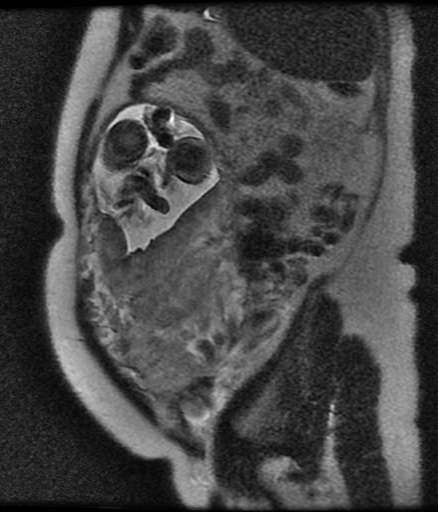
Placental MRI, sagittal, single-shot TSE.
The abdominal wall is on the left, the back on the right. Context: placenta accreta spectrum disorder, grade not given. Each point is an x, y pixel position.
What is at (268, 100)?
Maternal bowel.
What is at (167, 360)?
Placenta.
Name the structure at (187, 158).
Fetal limb.
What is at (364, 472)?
Gluteal muscle.
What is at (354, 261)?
Subcutaneous fat.